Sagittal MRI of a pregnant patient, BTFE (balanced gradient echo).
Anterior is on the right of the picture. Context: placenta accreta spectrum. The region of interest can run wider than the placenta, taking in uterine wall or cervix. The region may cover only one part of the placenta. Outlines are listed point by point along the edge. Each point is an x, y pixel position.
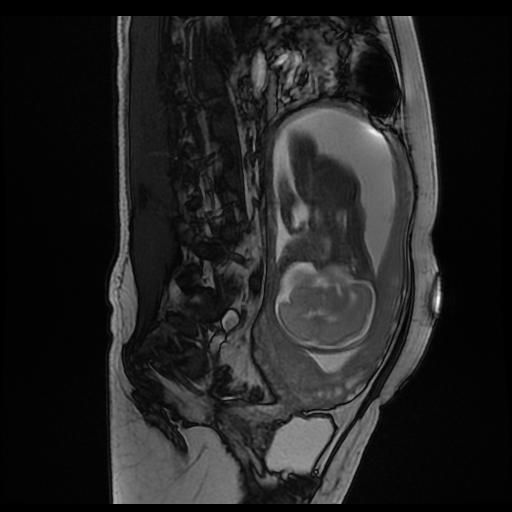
Measurements: From top to bottom the placental region of interest covers roughly 40% of the picture.
Placental region of interest: outline (397, 204) (380, 260) (379, 302) (370, 335) (344, 366) (326, 371) (286, 341) (267, 297) (260, 311) (254, 326) (254, 360) (278, 396) (298, 409) (329, 409) (353, 400) (364, 390) (395, 338) (407, 283) (408, 227) (404, 209).